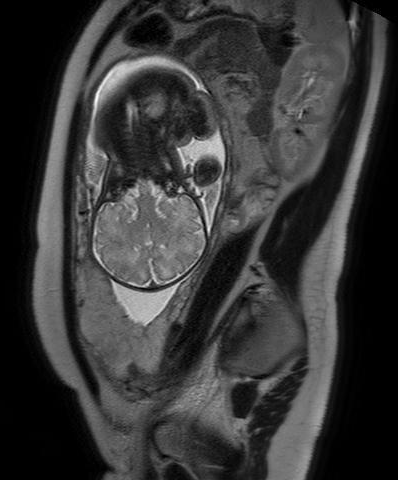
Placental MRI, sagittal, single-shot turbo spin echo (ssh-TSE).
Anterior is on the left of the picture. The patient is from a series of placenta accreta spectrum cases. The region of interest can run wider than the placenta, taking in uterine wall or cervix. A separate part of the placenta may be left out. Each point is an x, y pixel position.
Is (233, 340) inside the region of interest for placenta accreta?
No.
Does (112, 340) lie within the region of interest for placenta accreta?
Yes, it is inside.
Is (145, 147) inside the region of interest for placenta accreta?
No, it lies outside the region.